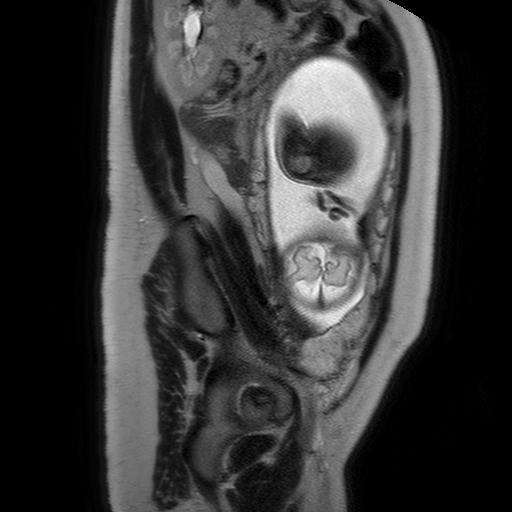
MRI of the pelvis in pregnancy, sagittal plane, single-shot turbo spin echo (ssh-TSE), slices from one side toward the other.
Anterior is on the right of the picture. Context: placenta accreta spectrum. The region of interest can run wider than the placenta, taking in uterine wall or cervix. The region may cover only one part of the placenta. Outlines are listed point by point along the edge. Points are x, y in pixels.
Image 1: placenta accreta region of interest, outline 367,296 325,332 308,337 297,371 310,376 333,372 348,347 363,334.
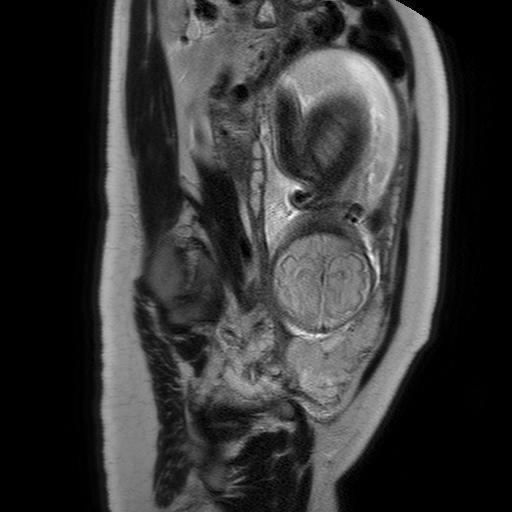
Image 2: region of interest, outline 378,292 343,331 315,345 302,337 290,343 285,377 300,396 324,406 339,393 374,334 381,308.
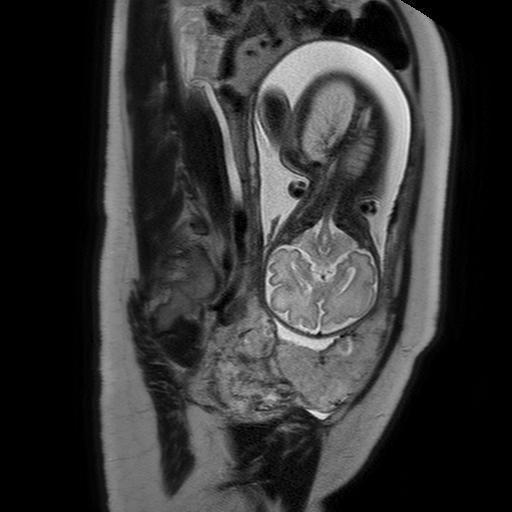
Image 3: region of interest, outline 390,288 360,330 321,351 273,340 250,298 219,358 219,392 247,402 296,398 315,408 340,402 378,354.
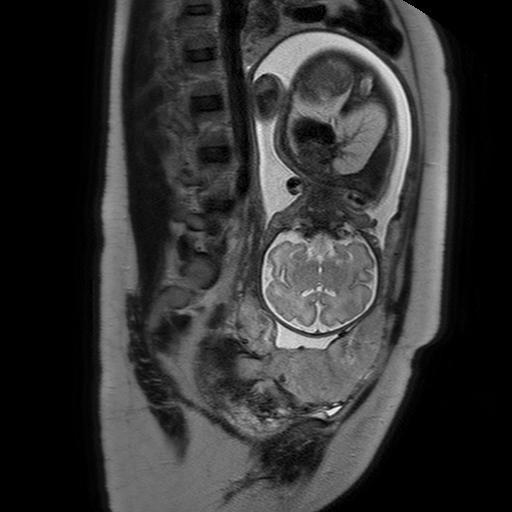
Image 4: region of interest, outline 254,192 240,241 235,288 225,318 204,350 205,372 226,396 266,415 284,417 332,408 353,393 377,356 395,260 404,242 406,202 386,237 380,286 370,312 328,348 288,350 274,343 274,327 255,297 253,264 262,217.
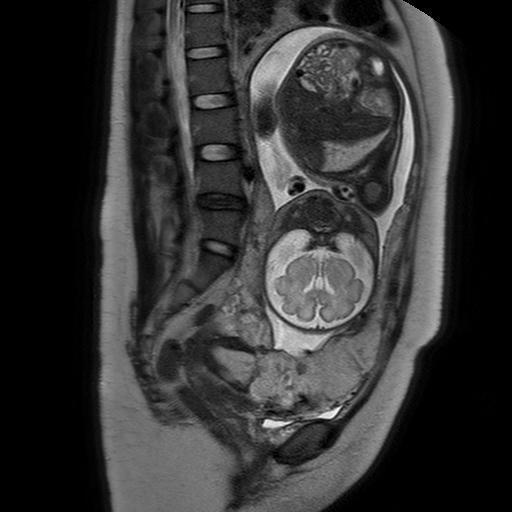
Image 5: region of interest, outline 260,178 254,181 253,220 242,254 190,349 187,367 201,392 227,413 305,419 348,399 374,366 394,294 406,207 386,233 380,283 364,314 326,346 295,358 271,347 258,293 272,207.
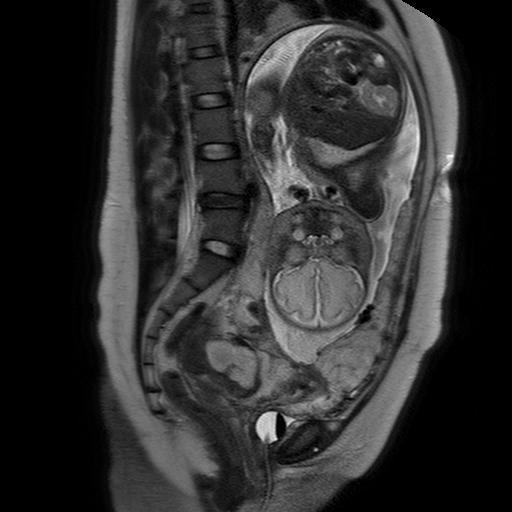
Image 6: region of interest, outline 250,160 246,181 249,217 241,260 222,279 219,298 203,313 187,341 189,380 243,411 272,410 300,418 324,418 346,409 379,367 391,331 417,202 403,203 386,272 371,308 354,330 326,345 316,362 299,364 286,359 273,343 265,318 262,287 269,200.
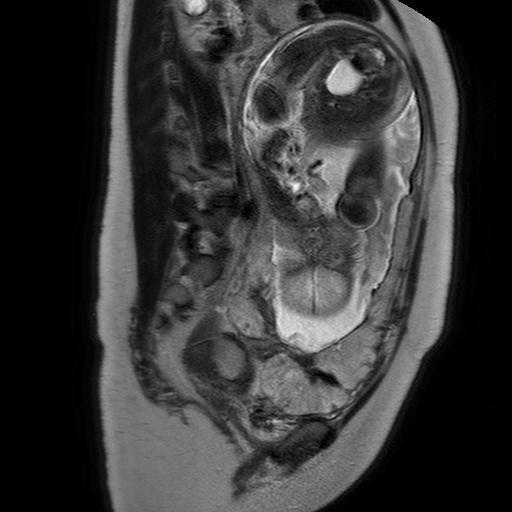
Image 7: region of interest, outline 254,166 250,176 259,210 187,356 198,379 229,397 254,421 336,416 385,364 384,341 411,237 412,200 404,197 401,204 393,251 366,316 345,337 301,356 274,335 268,215.
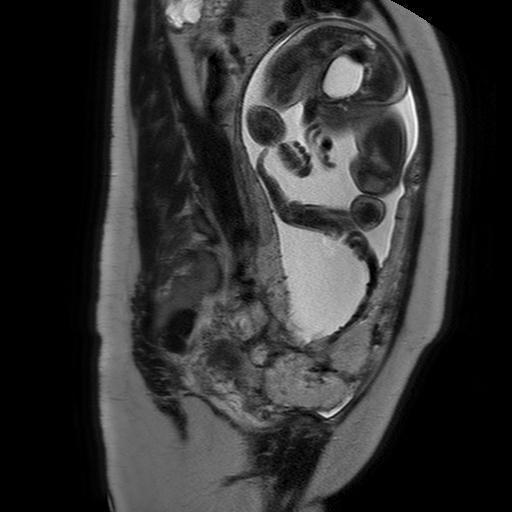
Image 8: region of interest, outline 238,142 243,170 243,234 238,260 194,360 199,384 220,391 249,411 327,409 342,404 367,372 391,318 400,287 410,198 400,202 368,309 334,335 313,345 296,346 290,338 275,219.
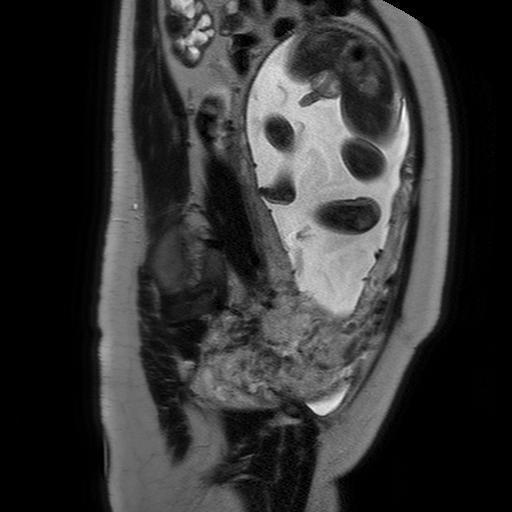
Image 9: region of interest, outline 407,163 390,232 358,302 339,318 300,297 269,212 249,186 251,219 271,276 250,304 222,315 205,342 195,370 201,394 217,405 252,411 341,382 378,321 398,263 409,206.
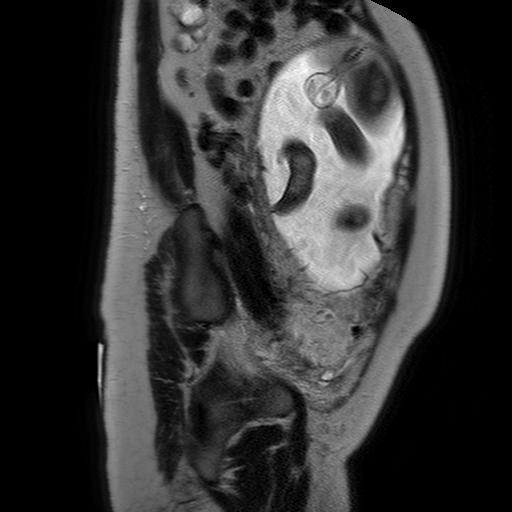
Image 10: region of interest, outline 399,190 387,193 380,264 346,291 315,290 269,211 255,210 282,305 274,331 259,344 261,361 317,376 341,362 380,302.
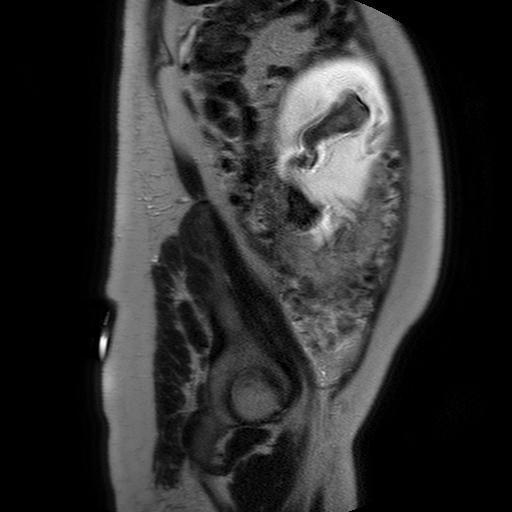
Image 11: region of interest, outline 395,179 374,181 353,223 333,244 309,244 286,228 275,235 299,293 348,307 377,286 392,239.